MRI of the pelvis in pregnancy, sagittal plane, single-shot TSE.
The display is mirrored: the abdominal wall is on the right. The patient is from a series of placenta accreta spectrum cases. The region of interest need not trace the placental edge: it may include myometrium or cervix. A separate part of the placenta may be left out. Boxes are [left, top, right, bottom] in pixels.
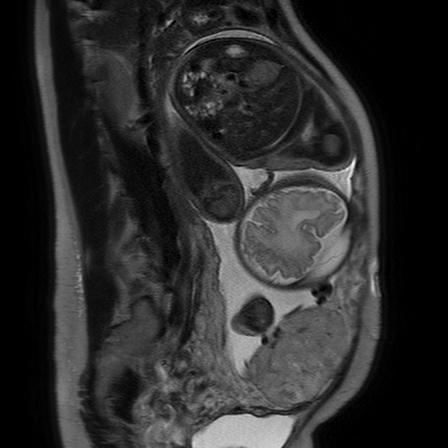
- The placental region of interest takes up about 4% of the picture's area.
Position of the placental region of interest: box [248, 307, 356, 407].